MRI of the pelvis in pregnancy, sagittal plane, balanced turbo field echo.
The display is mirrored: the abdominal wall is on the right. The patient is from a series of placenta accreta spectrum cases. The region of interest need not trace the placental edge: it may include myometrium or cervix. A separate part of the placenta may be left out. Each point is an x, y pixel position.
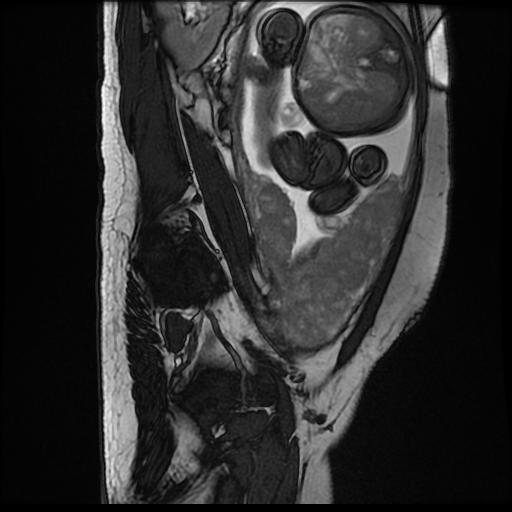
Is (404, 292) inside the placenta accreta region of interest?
No, it is outside.
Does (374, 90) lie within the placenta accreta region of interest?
No, it is outside.
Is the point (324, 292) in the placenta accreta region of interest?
Yes.